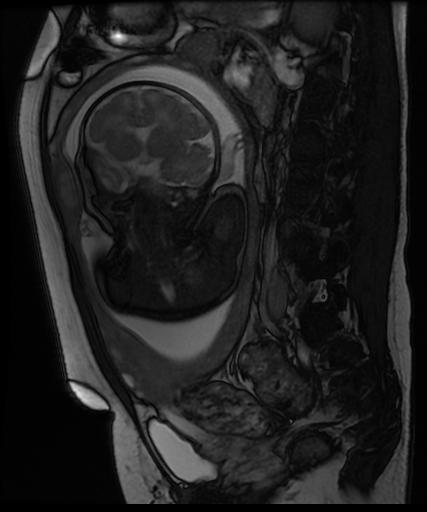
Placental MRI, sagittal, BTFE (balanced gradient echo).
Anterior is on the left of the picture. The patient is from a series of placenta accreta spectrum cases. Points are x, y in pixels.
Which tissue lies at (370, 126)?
Paraspinal muscle.
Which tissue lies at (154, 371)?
Placenta.
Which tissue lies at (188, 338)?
Amniotic fluid.
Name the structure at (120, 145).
Fetal brain.
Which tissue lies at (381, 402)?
Gluteal muscle.